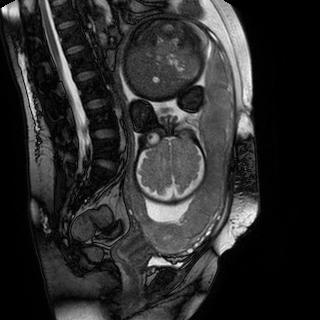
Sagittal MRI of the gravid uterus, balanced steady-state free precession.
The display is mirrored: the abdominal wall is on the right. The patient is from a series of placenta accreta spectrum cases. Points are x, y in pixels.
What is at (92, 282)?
Rectum or sigmoid colon.
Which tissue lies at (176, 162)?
Fetal brain.
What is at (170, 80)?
Fetal trunk.
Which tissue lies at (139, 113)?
Fetal limb.
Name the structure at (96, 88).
Maternal vertebral body.